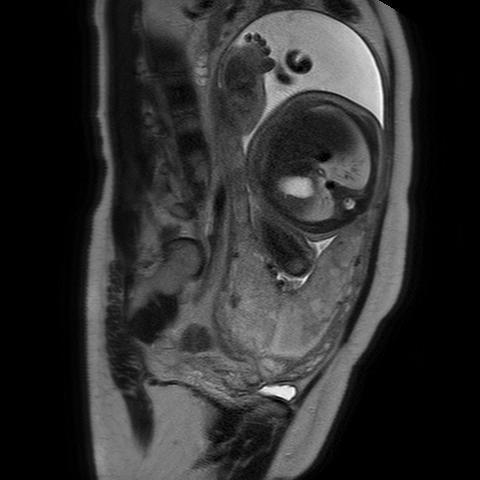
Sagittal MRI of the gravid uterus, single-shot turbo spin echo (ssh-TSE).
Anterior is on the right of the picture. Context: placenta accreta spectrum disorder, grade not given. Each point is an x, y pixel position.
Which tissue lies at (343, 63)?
Amniotic fluid.
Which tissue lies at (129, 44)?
Paraspinal muscle.
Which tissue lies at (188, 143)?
Iliopsoas muscle.
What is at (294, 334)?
Placenta.